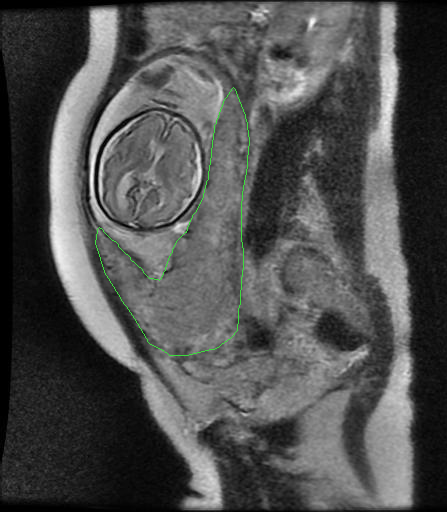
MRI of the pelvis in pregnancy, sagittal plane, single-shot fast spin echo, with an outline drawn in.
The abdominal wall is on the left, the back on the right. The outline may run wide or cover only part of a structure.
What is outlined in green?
The placenta accreta region of interest. It fills about 7% of the picture. It spans about 50% of the picture's height.